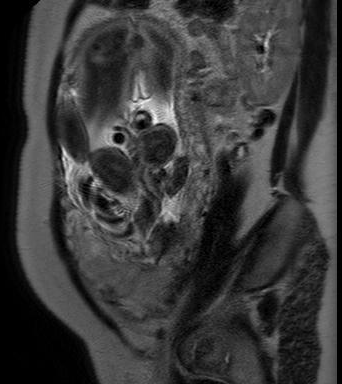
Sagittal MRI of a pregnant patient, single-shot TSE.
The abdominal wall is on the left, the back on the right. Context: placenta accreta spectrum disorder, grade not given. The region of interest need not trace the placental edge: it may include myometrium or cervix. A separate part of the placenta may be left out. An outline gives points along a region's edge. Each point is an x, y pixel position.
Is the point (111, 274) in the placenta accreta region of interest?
Yes.
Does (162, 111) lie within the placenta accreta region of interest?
No, it lies outside the region.
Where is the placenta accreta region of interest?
Placenta accreta region of interest: outline 210,154 209,193 178,303 159,321 137,319 115,308 92,286 70,248 67,208 78,207 83,219 98,228 120,255 155,262 174,245 188,191.